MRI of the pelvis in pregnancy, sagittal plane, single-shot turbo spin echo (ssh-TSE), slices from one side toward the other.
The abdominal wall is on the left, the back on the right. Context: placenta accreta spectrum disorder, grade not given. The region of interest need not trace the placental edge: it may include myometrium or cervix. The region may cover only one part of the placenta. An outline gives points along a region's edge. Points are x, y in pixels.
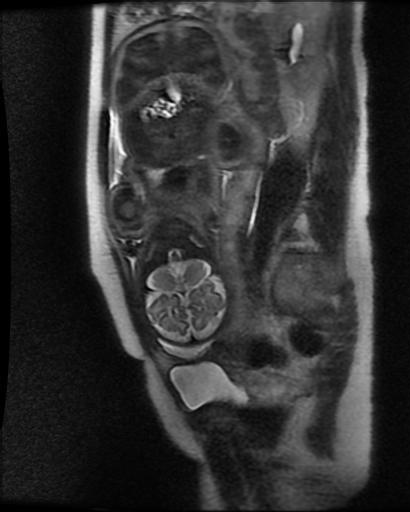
Image 1: region of interest for placenta accreta, outline 234,88 242,116 263,135 264,159 253,201 246,216 244,236 253,311 240,339 226,341 219,339 229,326 235,305 221,252 221,223 229,181 249,162 252,134 252,130 234,112 229,97.
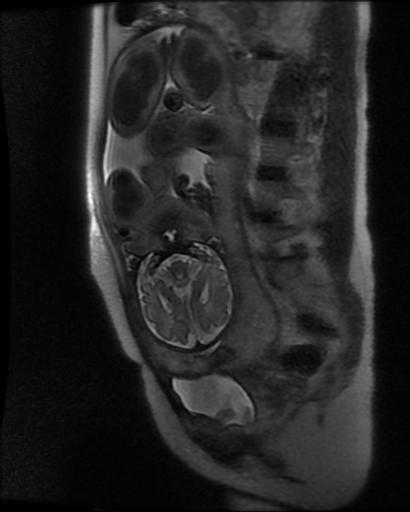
Image 2: region of interest, outline 230,93 245,114 243,151 236,185 241,231 253,268 277,319 265,365 293,372 301,380 296,401 287,400 280,409 271,413 267,413 233,375 224,370 196,376 182,375 164,365 151,352 146,340 172,352 209,355 232,330 240,308 237,267 217,221 218,201 209,172 211,167 230,156 233,141 221,105.
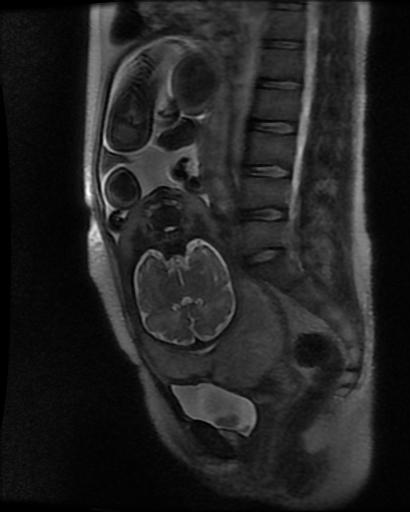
Image 3: region of interest, outline 226,83 231,88 230,170 238,207 238,265 272,296 285,318 287,362 298,372 301,387 287,405 258,402 240,389 203,375 171,378 151,364 140,342 140,336 165,350 202,354 229,334 240,314 230,241 211,202 203,172 206,127.
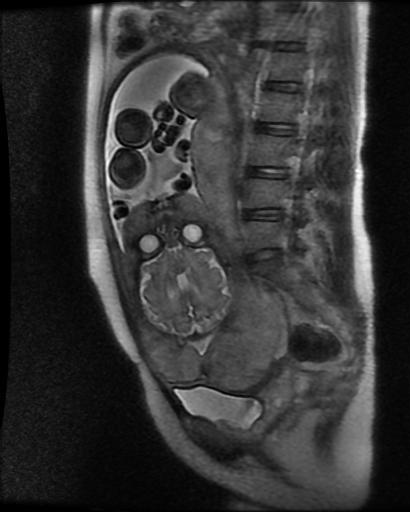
Image 4: region of interest, outline 219,68 240,114 242,139 235,202 244,274 267,284 283,302 287,359 297,371 287,395 236,393 206,378 164,378 132,326 133,319 157,336 202,355 235,312 236,269 227,241 199,189 194,163 195,130 217,100.
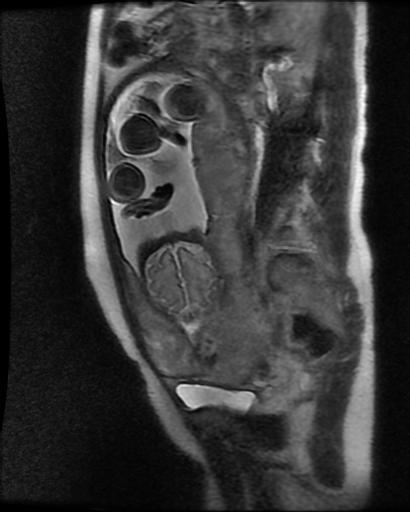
Image 5: region of interest, outline 215,83 240,108 249,140 244,231 261,298 276,329 267,380 252,388 222,387 199,376 163,374 143,354 127,312 121,279 122,259 132,268 144,301 154,312 169,316 192,347 218,312 227,293 228,274 214,250 212,216 195,147 196,126 207,119.
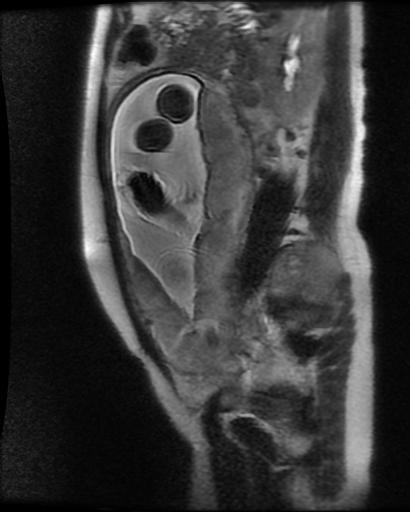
Image 6: region of interest, outline 211,81 225,92 249,134 253,173 253,204 236,284 243,304 241,362 240,370 229,374 176,370 154,345 136,312 124,273 124,258 133,257 171,304 191,319 197,289 196,250 207,223 201,94.
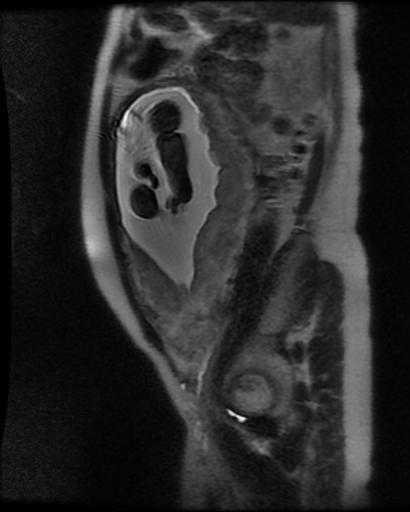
Image 7: region of interest, outline 193,83 220,97 252,143 256,187 220,337 201,364 173,349 145,313 125,272 122,244 122,231 179,291 192,287 197,233 218,207 214,189 227,169 225,161 216,161 212,135 201,125.
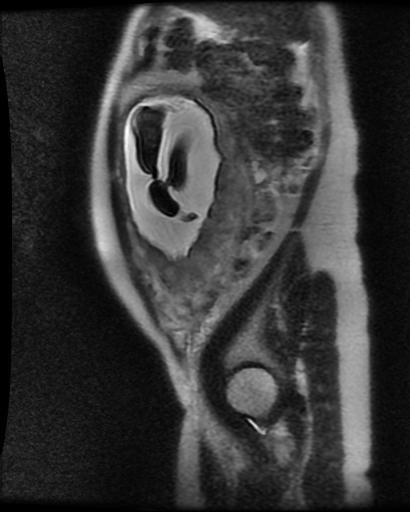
Image 8: region of interest, outline 202,96 222,105 239,133 254,177 250,225 218,300 187,323 167,324 133,266 127,220 142,244 159,250 167,263 194,249 216,199 223,161 213,117 195,100.